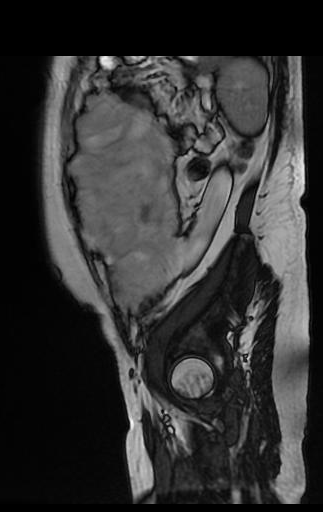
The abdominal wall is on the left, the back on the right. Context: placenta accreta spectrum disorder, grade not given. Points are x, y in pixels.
Sagittal MRI of the gravid uterus, balanced steady-state free precession.
Maternal kidney: (243, 92).
Placenta: (147, 213).
Subcutaneous fat: (279, 249) and (284, 374).
Hip bone: (213, 314).
Femoral head: (185, 376).
Hip or thigh muscle: (201, 464).
Gluteal muscle: (257, 467).